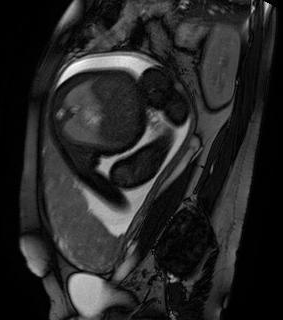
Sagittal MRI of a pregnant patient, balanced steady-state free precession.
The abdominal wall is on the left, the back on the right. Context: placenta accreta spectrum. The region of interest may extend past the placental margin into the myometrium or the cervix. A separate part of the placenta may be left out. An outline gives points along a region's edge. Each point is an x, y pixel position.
Placenta accreta region of interest: outline 45,134 69,174 71,187 85,200 85,209 97,217 107,233 118,238 123,235 110,270 80,270 65,259 52,240 42,189 41,145.
The region spans about 45% of the picture's height.